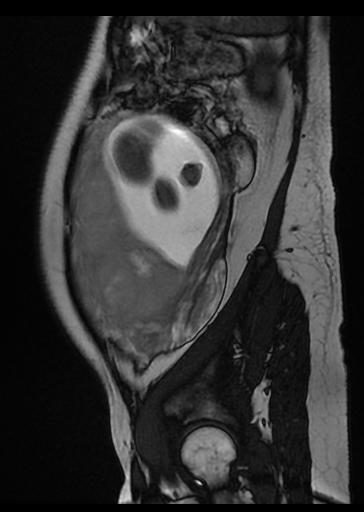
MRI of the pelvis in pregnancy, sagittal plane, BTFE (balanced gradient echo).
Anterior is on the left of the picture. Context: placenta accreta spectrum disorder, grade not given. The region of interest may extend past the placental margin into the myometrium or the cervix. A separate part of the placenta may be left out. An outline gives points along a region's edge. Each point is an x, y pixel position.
The placenta accreta region of interest takes up about 8% of the picture's area.
Position of the placenta accreta region of interest: outline (114, 121) (100, 151) (123, 223) (136, 240) (188, 267) (192, 287) (192, 326) (143, 367) (95, 316) (74, 269) (69, 211) (88, 134).